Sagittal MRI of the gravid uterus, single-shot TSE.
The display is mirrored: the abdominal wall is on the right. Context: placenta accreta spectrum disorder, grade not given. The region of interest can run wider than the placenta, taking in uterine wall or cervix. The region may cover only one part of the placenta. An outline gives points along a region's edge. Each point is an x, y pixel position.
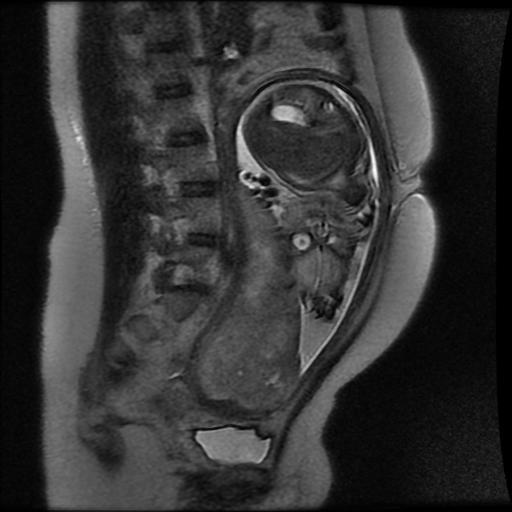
The region of interest for placenta accreta fills about 6% of the picture. From top to bottom the region covers roughly 45% of the picture.
Position of the region of interest for placenta accreta: outline 231,181 239,232 232,277 182,372 201,406 228,419 281,408 299,365 296,295 277,225 261,201.